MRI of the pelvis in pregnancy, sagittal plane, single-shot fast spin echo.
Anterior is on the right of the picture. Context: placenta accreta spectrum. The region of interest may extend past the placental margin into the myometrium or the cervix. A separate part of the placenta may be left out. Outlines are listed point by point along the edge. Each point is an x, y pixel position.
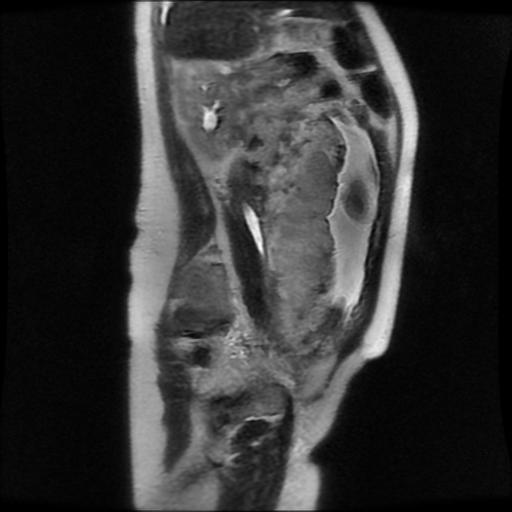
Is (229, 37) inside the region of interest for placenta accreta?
No.
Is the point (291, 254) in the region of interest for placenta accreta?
Yes, it is inside.
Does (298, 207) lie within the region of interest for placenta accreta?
Yes, it is inside.
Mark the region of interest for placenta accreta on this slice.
Region of interest for placenta accreta: outline 324,100 308,101 273,134 262,222 270,323 296,348 316,354 332,347 343,325 340,308 329,301 337,237 326,222 344,147 326,111 342,108 339,101.